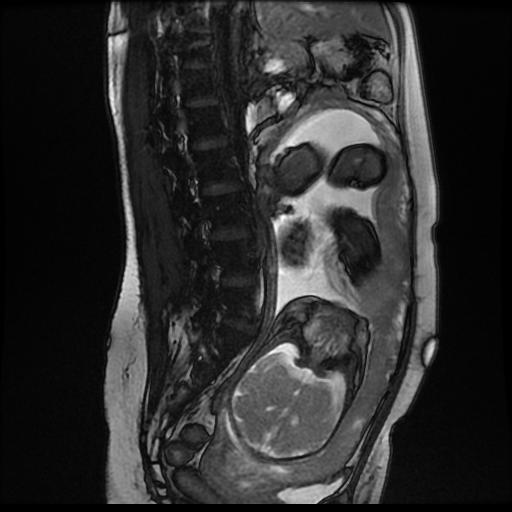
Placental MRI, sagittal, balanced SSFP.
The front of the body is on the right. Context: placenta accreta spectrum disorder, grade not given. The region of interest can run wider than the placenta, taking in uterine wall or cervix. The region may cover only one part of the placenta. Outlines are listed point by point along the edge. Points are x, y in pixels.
The placental region of interest fills about 5% of the picture. It spans about 65% of the picture's height.
Position of the placental region of interest: outline (398, 164) (384, 181) (381, 193) (381, 214) (389, 240) (388, 257) (375, 290) (372, 359) (356, 400) (333, 441) (314, 460) (295, 467) (252, 462) (245, 458) (230, 442) (220, 417) (213, 442) (203, 460) (203, 475) (219, 486) (244, 492) (309, 487) (332, 480) (347, 462) (372, 409) (394, 376) (407, 321) (411, 280) (409, 204).